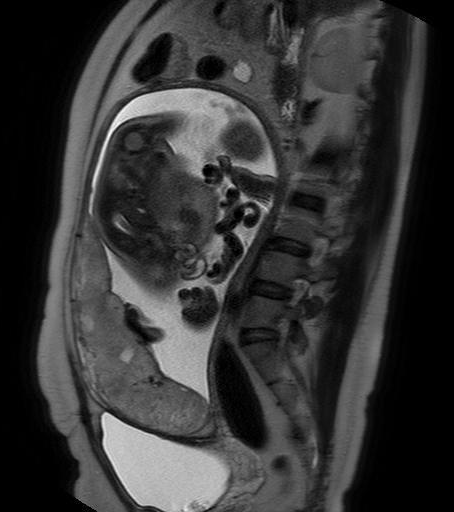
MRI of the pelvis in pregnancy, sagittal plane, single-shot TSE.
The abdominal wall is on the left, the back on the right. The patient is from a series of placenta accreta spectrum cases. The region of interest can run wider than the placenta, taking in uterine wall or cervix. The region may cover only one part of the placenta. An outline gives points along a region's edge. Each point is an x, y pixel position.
Position of the placenta accreta region of interest: outline 84,214 103,253 108,288 122,303 133,336 162,376 207,404 215,426 205,437 164,436 124,421 87,390 71,305 73,245.
The region takes up about 5% of the picture's area. It spans about 45% of the picture's height.